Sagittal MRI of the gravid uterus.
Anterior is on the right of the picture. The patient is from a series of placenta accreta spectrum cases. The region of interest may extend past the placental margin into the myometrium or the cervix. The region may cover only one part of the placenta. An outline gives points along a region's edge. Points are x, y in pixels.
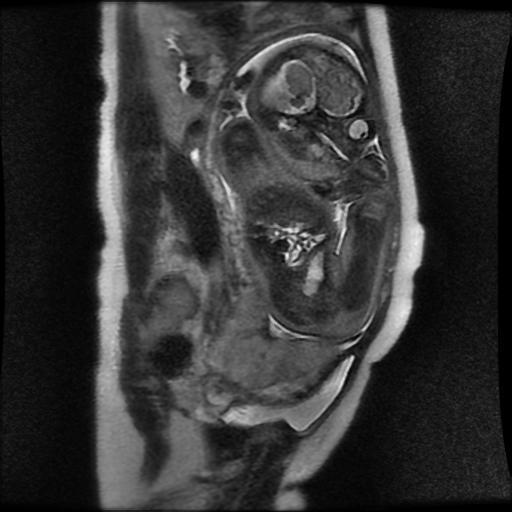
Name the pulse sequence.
Single-shot turbo spin echo (ssh-TSE).
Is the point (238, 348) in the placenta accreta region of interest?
Yes.
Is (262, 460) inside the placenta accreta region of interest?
No, it is outside.
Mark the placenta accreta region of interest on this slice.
Placenta accreta region of interest: outline (223, 245) (223, 285) (201, 347) (210, 375) (246, 396) (293, 401) (320, 384) (336, 355) (316, 341) (271, 339) (262, 307).